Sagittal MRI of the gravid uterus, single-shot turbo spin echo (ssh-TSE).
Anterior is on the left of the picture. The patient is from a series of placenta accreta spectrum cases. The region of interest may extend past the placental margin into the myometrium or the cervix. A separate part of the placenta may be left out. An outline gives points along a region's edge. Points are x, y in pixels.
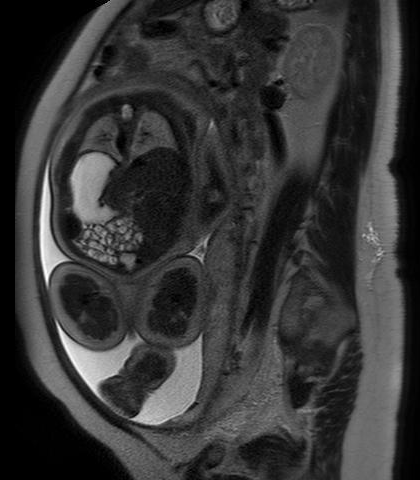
Placental region of interest: outline 233,212 239,215 239,250 235,301 224,360 210,403 197,420 183,429 168,428 165,427 197,403 203,384 205,331 213,305 213,272 206,256 216,230.
The region spans about 45% of the picture's height. At its thickest the region measures about 15% of its long extent.